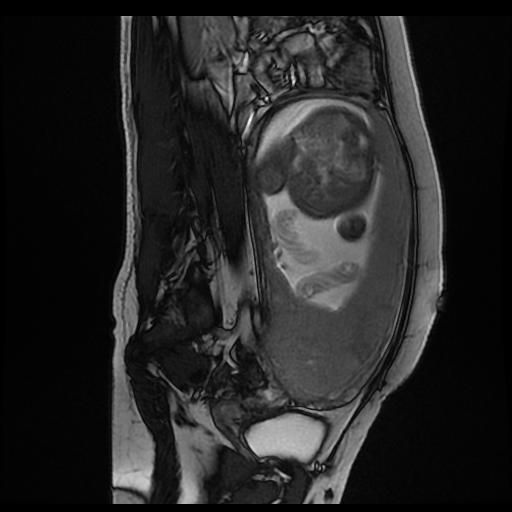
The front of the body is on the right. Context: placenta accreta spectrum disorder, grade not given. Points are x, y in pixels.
Sagittal MRI of the gravid uterus, balanced SSFP.
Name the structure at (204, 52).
Maternal kidney.
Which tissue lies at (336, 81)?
Maternal bowel.
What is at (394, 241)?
Placenta.
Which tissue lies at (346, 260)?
Umbilical cord.
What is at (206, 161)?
Iliopsoas muscle.